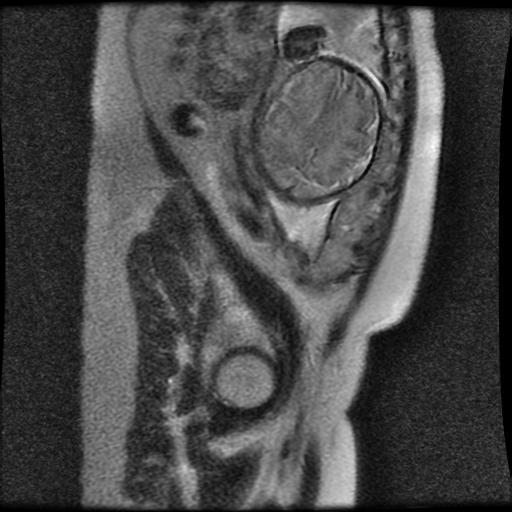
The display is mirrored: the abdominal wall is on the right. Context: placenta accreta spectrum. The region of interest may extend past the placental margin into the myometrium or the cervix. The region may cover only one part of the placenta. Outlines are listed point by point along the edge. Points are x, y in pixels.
MRI of the pelvis in pregnancy, sagittal plane, single-shot turbo spin echo (ssh-TSE).
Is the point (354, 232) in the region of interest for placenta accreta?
Yes.
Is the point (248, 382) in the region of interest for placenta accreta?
No, it lies outside the region.
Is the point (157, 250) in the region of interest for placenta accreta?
No, it is outside.
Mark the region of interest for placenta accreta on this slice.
Region of interest for placenta accreta: outline (387, 106) (381, 156) (358, 192) (336, 213) (320, 250) (309, 261) (283, 237) (293, 274) (303, 283) (320, 289) (343, 286) (371, 258) (393, 181) (398, 144).